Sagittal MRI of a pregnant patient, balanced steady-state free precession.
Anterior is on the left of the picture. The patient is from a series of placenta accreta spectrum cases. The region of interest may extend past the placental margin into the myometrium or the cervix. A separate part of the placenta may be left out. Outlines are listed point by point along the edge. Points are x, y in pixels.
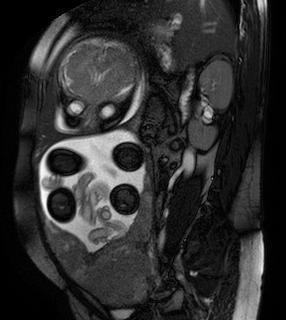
Position of the placental region of interest: outline 148,166 153,175 155,288 134,305 108,307 71,279 59,264 42,210 50,223 81,239 86,251 99,251 115,239 127,237 145,188.
- The region spans about 45% of the picture's height.
- It takes up about 8% of the picture's area.